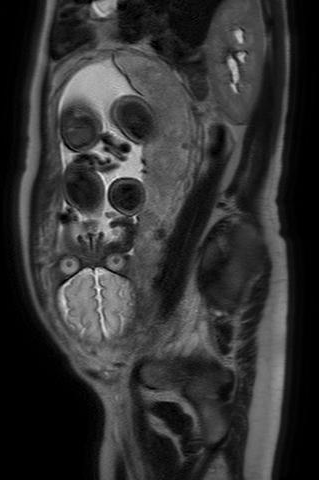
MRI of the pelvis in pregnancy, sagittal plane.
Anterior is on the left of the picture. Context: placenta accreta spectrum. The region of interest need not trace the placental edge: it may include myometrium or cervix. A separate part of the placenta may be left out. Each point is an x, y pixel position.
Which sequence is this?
Single-shot fast spin echo.
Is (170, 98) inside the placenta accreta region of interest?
Yes, it lies within the region.
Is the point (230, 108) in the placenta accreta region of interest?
No.